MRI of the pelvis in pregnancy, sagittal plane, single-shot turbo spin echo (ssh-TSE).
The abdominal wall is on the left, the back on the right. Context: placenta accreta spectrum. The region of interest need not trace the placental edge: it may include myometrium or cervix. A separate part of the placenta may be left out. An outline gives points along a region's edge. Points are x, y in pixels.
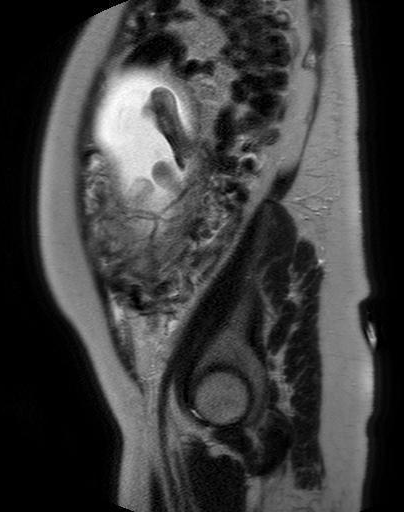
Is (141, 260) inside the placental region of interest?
Yes, it lies within the region.
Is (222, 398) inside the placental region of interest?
No.
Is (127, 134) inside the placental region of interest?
No.
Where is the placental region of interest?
Placental region of interest: outline 93,168 115,188 124,224 155,234 202,182 206,232 195,266 178,283 136,303 108,280 86,200.